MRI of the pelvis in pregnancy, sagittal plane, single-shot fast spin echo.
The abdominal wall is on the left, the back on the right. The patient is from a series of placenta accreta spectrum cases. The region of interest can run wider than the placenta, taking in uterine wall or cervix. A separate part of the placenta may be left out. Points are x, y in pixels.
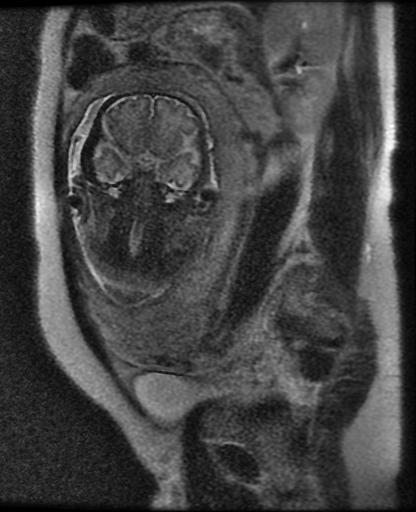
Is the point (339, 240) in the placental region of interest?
No, it is outside.
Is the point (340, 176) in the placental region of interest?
No, it lies outside the region.
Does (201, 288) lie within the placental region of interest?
Yes, it lies within the region.